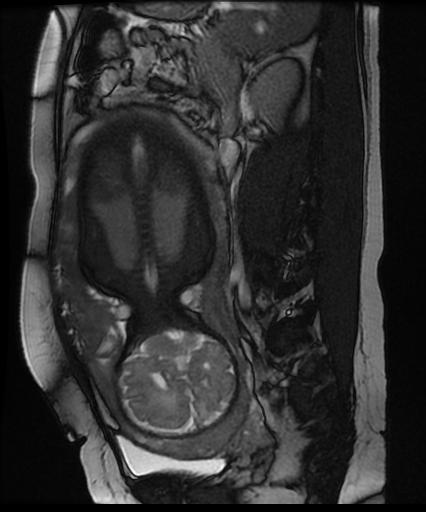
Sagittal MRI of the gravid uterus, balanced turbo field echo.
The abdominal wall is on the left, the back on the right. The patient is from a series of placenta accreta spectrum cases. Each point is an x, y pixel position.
{"fetal trunk": "(154, 133) and (168, 207)", "paraspinal muscle": "(329, 214)", "iliopsoas muscle": "(264, 243)", "placenta": "(106, 319)", "fetal brain": "(161, 351) and (209, 388)", "subcutaneous fat": "(362, 475)"}